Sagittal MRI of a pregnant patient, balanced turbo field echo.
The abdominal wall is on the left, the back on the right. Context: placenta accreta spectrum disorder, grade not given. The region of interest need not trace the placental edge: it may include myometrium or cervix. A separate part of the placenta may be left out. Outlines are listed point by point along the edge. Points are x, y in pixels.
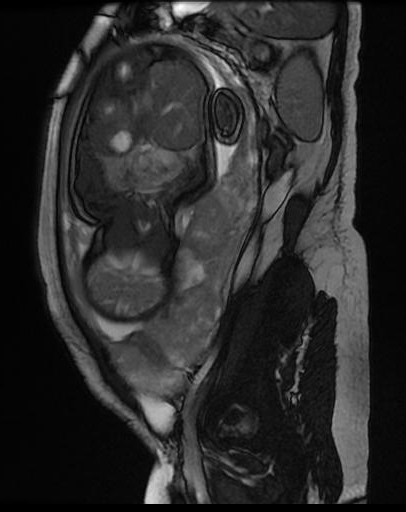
Placenta accreta region of interest: outline 253,133 258,199 213,339 184,393 171,400 147,396 115,368 104,343 127,339 177,293 188,227.
- The region takes up about 7% of the picture's area.
- It is at most about 25% as thick as it is long.